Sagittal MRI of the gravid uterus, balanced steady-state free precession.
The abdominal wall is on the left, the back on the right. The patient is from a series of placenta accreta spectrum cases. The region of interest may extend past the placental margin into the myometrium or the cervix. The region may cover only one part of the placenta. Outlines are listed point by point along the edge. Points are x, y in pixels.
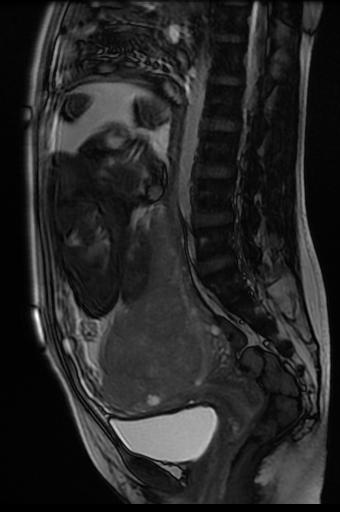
Region of interest for placenta accreta: outline (159, 205) (178, 212) (198, 291) (238, 366) (262, 389) (260, 418) (228, 440) (219, 416) (201, 398) (142, 415) (127, 414) (104, 398) (111, 334) (120, 315) (148, 292) (154, 266) (150, 219).
The region fills about 10% of the picture.